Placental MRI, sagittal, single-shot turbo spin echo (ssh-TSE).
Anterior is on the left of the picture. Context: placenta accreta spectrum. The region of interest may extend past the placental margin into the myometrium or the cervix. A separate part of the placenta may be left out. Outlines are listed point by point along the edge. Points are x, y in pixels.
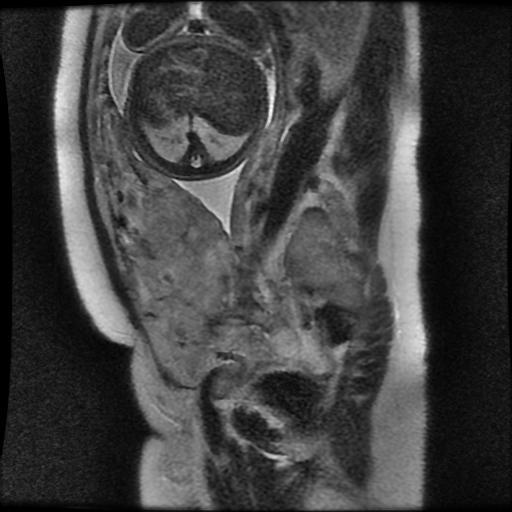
- From top to bottom the region of interest for placenta accreta covers roughly 45% of the picture.
Position of the region of interest for placenta accreta: outline 274,125 282,132 245,311 195,346 154,326 136,294 115,230 118,178 133,156 195,198 231,235 238,178.